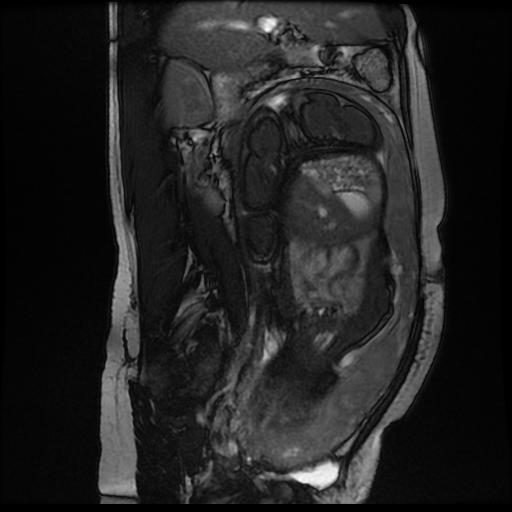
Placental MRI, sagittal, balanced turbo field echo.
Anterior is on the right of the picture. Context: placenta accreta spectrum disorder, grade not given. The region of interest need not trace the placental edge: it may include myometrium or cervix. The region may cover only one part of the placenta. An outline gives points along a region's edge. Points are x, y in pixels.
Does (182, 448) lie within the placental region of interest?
No, it is outside.
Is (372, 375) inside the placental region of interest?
Yes, it lies within the region.
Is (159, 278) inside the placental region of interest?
No, it lies outside the region.
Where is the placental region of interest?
Placental region of interest: outline 388,125 392,236 400,272 391,328 351,366 310,425 280,434 256,433 249,418 247,380 243,406 235,417 237,438 249,459 277,471 307,470 324,460 359,426 389,386 402,359 417,301 416,212 407,150 398,131.